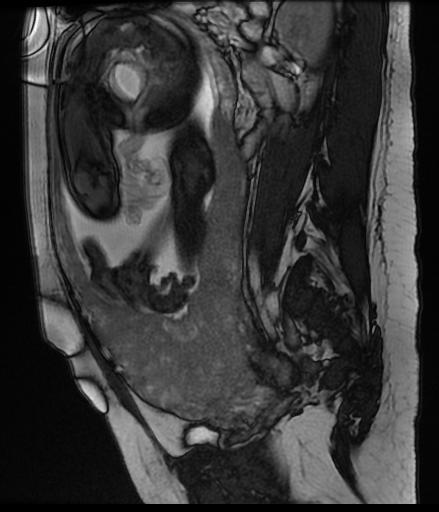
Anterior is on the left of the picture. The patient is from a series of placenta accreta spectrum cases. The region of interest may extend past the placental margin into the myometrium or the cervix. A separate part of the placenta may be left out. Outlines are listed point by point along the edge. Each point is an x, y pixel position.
MRI of the pelvis in pregnancy, sagittal plane, balanced turbo field echo.
- The region of interest for placenta accreta fills about 11% of the picture.
Region of interest for placenta accreta: outline (219, 109) (230, 124) (246, 177) (241, 292) (256, 338) (248, 354) (274, 392) (253, 426) (242, 429) (220, 429) (206, 420) (194, 422) (147, 404) (111, 365) (93, 333) (58, 258) (53, 228) (55, 197) (75, 254) (99, 299) (114, 300) (137, 316) (182, 322) (199, 287) (201, 255) (208, 238) (209, 212) (217, 186) (214, 131).